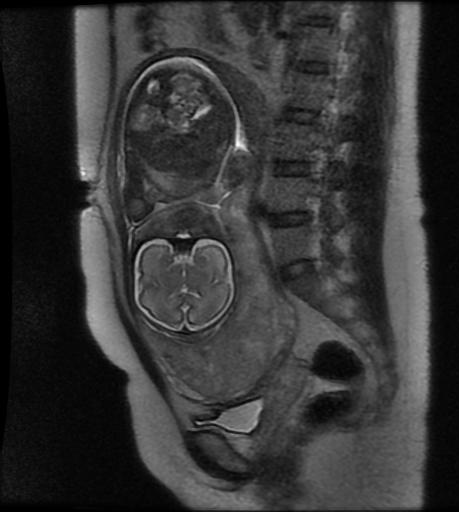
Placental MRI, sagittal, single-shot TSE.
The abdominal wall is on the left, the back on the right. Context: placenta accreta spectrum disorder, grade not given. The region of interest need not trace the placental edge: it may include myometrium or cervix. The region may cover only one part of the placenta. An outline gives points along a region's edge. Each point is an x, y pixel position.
Placenta accreta region of interest: outline 249,187 250,209 296,321 286,358 261,389 233,403 208,405 184,397 166,380 138,321 198,346 217,335 241,293 237,254 221,210 230,195.
At its thickest the region measures about 30% of its long extent.